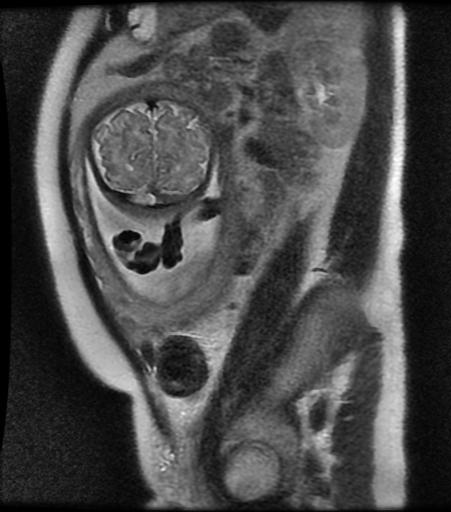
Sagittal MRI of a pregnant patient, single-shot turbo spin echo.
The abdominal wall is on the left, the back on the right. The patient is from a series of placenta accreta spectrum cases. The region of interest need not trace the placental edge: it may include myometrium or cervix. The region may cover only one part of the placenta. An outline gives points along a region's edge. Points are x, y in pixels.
Region of interest for placenta accreta: outline (82, 155) (101, 248) (116, 276) (141, 303) (165, 306) (203, 284) (224, 233) (228, 198) (236, 188) (241, 228) (233, 274) (219, 296) (179, 326) (136, 340) (113, 312) (88, 262) (71, 185) (71, 174).
The region fills about 3% of the picture.